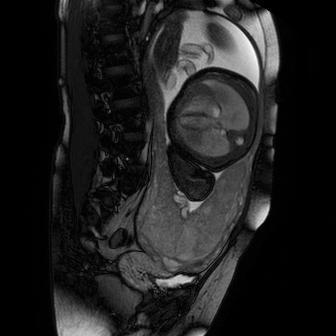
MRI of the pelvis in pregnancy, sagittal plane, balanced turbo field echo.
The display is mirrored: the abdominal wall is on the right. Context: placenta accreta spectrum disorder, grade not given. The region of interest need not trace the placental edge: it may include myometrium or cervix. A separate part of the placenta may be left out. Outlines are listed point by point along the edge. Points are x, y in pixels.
The placental region of interest spans about 50% of the picture's height.
Position of the placental region of interest: outline 155,105 151,171 136,210 136,235 156,266 193,275 208,267 230,237 245,207 251,162 245,159 235,165 210,198 184,219 171,199 164,163 164,125.